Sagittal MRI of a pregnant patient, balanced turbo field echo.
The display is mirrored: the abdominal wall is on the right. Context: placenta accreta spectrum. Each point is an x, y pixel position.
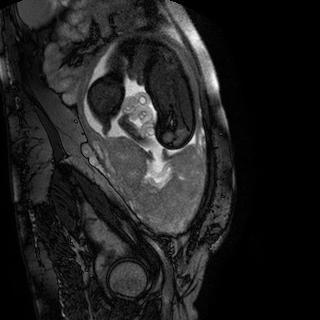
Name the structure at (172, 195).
Placenta.
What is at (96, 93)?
Fetal limb.
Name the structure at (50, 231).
Gluteal muscle.
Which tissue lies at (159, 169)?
Amniotic fluid.